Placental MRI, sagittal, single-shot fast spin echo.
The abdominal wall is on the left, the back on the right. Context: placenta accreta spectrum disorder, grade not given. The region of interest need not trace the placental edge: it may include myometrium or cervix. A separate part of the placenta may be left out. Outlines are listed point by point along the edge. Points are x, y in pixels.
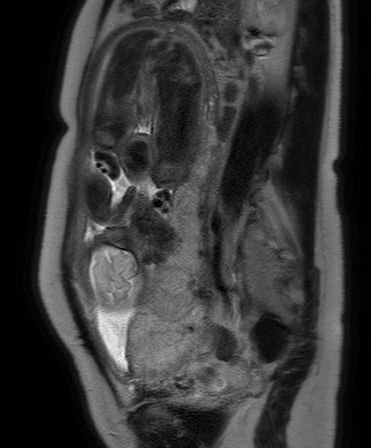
Placental region of interest: outline 208,112 213,114 213,152 205,188 205,342 194,374 164,387 145,385 131,373 128,343 156,270 179,249 172,203 197,167 198,139.
Measurements: At its thickest the region measures about 25% of its long extent.